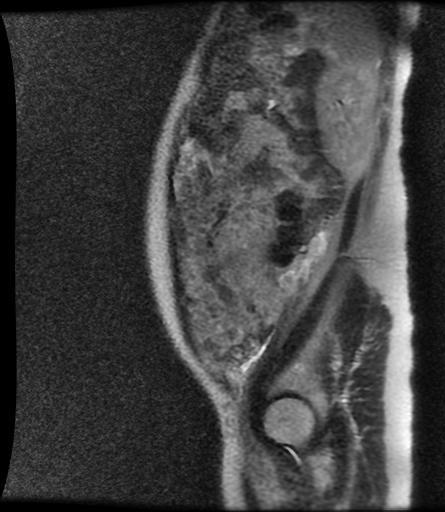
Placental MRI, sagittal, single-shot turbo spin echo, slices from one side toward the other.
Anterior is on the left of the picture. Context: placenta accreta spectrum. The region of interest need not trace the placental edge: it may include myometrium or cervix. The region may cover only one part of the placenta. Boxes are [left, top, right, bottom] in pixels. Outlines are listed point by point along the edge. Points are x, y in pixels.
Image 1: region of interest for placenta accreta, box [174, 160, 279, 366].
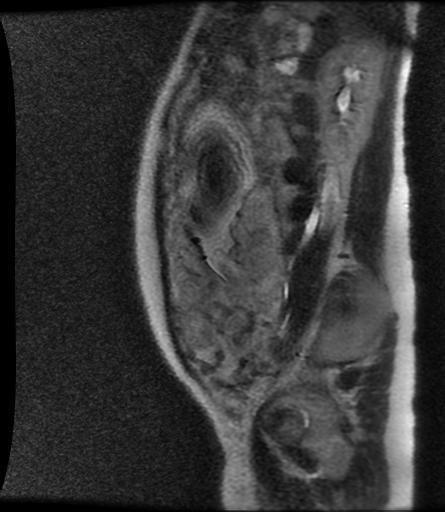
Image 2: region of interest, box [166, 182, 284, 394].
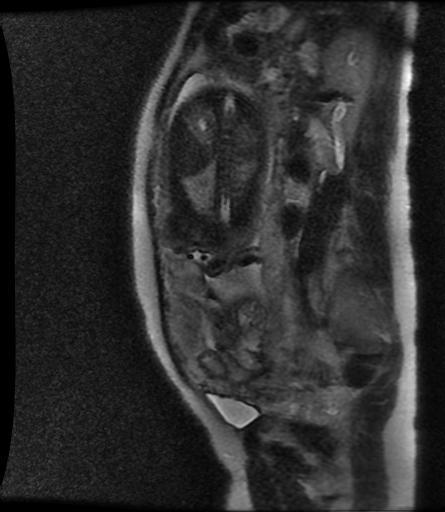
Image 3: region of interest, outline 276,204 308,320 335,351 327,406 315,417 287,417 201,390 174,356 168,326 164,252 201,269 204,330 216,350 261,368 280,358 284,321 271,303 263,264 265,217.
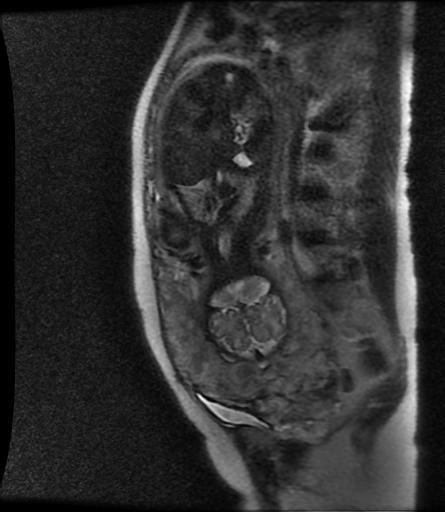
Image 4: region of interest, outline 273,240 296,258 310,299 332,325 338,352 326,403 301,420 274,420 194,390 172,358 160,309 154,244 197,294 208,338 236,362 270,367 293,320 284,288 259,259 259,250.
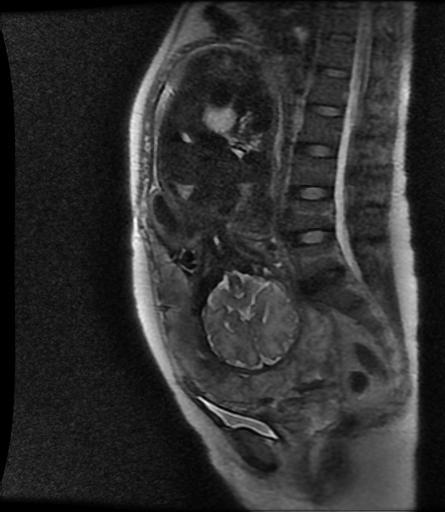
Image 5: region of interest, outline 147,232 156,237 186,281 209,360 224,371 257,380 286,367 301,340 310,305 327,318 334,331 334,403 328,423 314,429 280,427 225,410 199,394 170,342.
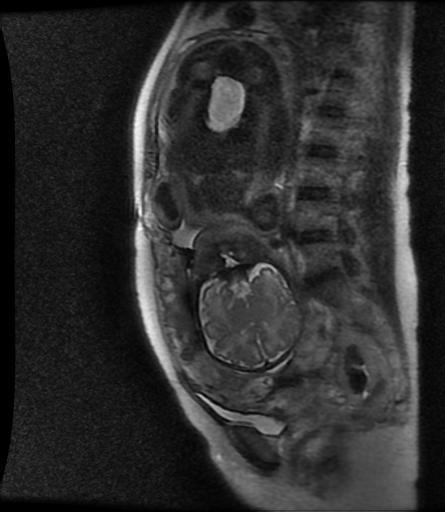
Image 6: region of interest, outline 153,225 168,233 181,259 199,342 216,362 238,373 285,366 305,330 297,294 329,314 335,329 334,357 341,374 340,397 329,416 320,421 295,421 237,411 190,387 162,321.
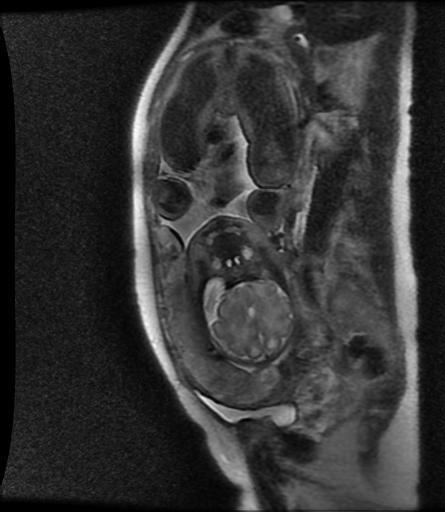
Image 7: region of interest, outline 162,226 179,236 185,293 210,345 229,363 254,371 280,363 298,321 286,267 302,281 341,347 338,386 324,405 243,407 201,392 187,378 166,319 150,238.
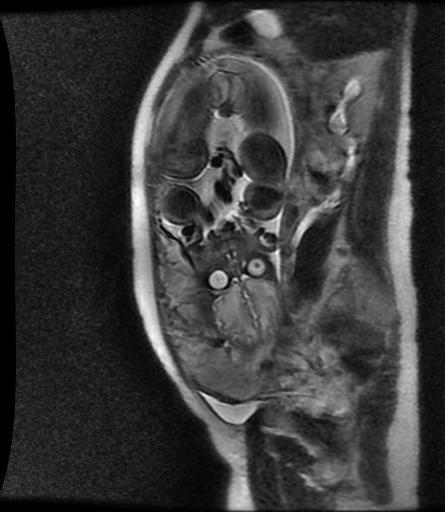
Image 8: region of interest, outline 152,228 181,246 195,277 198,302 212,328 228,354 252,366 262,367 272,360 280,343 285,324 282,257 288,246 288,288 294,317 332,342 342,368 345,402 329,410 276,395 234,399 201,390 173,353 161,316.
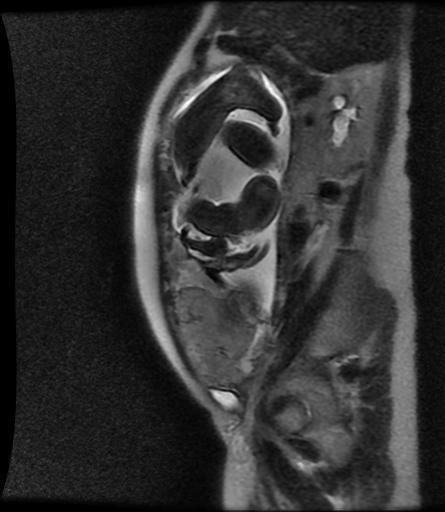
Image 9: region of interest, outline 167,228 224,291 249,331 250,341 236,355 235,370 253,371 266,335 270,345 259,365 238,386 206,387 187,367 166,295 162,261.
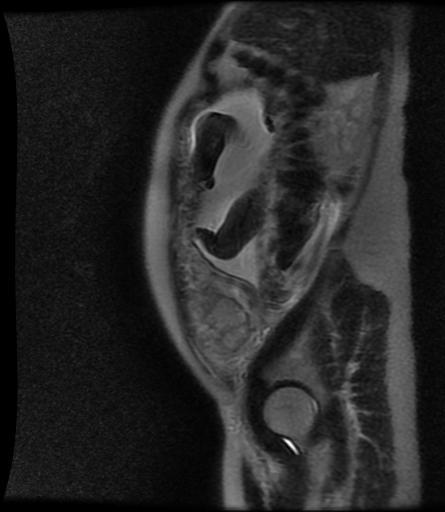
Image 10: region of interest, outline 185,157 194,192 189,230 198,250 242,278 266,309 280,311 236,367 218,367 186,324 174,258 174,193.